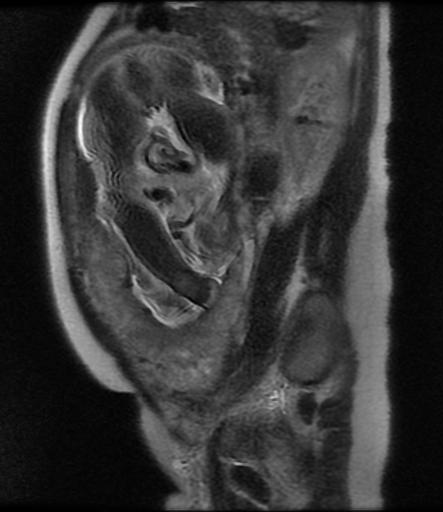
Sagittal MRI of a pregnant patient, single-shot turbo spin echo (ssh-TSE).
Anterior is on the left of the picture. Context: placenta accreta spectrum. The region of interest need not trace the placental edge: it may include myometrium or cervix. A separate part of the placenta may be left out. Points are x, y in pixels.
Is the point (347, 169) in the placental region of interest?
No.
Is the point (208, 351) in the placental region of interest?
Yes, it is inside.
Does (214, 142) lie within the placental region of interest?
No, it is outside.